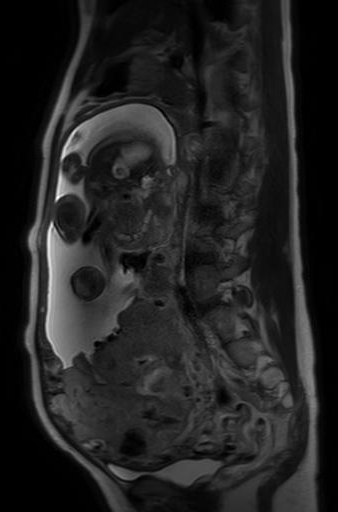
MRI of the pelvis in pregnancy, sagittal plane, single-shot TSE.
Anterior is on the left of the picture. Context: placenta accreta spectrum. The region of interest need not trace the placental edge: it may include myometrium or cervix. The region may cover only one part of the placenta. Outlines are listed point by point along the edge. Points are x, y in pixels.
- From top to bottom the placenta accreta region of interest covers roughly 45% of the picture.
- It takes up about 15% of the picture's area.
Position of the placenta accreta region of interest: outline 163,243 179,246 177,295 202,336 223,398 243,405 256,423 260,439 250,456 184,458 136,470 97,459 53,422 44,348 52,348 62,368 82,353 92,361 114,338 117,318 136,299.